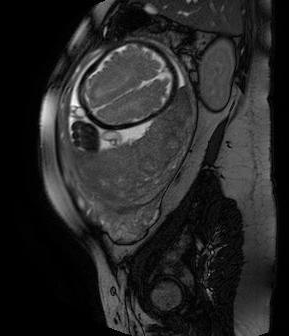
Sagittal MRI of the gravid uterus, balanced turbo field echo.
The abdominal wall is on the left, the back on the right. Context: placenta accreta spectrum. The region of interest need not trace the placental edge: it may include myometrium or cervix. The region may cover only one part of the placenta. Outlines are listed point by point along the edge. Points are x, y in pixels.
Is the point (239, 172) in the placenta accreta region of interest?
No.
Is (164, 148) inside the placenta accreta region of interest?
Yes, it lies within the region.
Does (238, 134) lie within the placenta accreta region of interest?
No, it lies outside the region.
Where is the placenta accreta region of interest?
Placenta accreta region of interest: outline (192, 84) (198, 106) (196, 131) (161, 197) (118, 211) (93, 203) (77, 182) (62, 141) (80, 153) (101, 153) (130, 144) (168, 110) (183, 88).